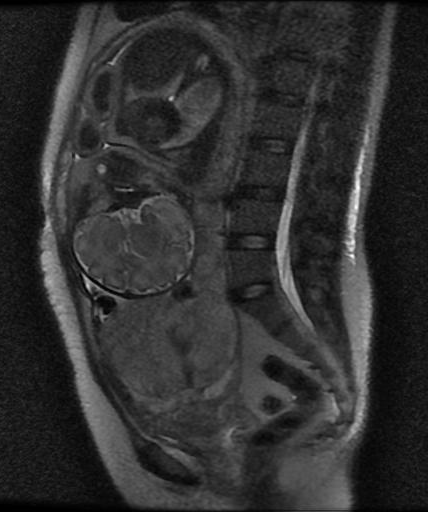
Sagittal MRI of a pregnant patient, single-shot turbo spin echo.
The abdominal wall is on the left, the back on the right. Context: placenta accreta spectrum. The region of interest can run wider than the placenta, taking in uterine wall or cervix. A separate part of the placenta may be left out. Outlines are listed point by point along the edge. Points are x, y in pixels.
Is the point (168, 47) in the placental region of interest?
No.
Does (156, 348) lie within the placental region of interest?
Yes, it lies within the region.
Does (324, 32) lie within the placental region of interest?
No, it lies outside the region.
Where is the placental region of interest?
Placental region of interest: outline (234, 105) (236, 148) (223, 231) (237, 349) (234, 405) (251, 421) (218, 446) (186, 445) (158, 435) (133, 413) (104, 374) (92, 336) (98, 314) (103, 321) (162, 296) (189, 306) (198, 198).